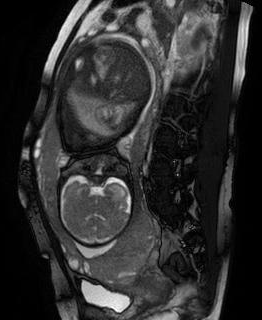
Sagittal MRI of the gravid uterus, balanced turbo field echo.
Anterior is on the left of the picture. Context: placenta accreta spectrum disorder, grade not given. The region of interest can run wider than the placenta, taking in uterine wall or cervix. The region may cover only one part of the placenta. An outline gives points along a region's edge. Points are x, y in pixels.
The region of interest for placenta accreta spans about 60% of the picture's height. It takes up about 10% of the picture's area.
Region of interest for placenta accreta: outline (52, 110) (62, 146) (55, 164) (56, 216) (61, 229) (87, 260) (97, 258) (109, 250) (126, 232) (135, 203) (132, 142) (148, 114) (152, 115) (141, 177) (146, 203) (161, 231) (157, 265) (171, 285) (167, 298) (162, 303) (149, 302) (138, 293) (123, 292) (106, 286) (92, 277) (76, 272) (68, 265) (43, 207) (35, 175) (33, 147).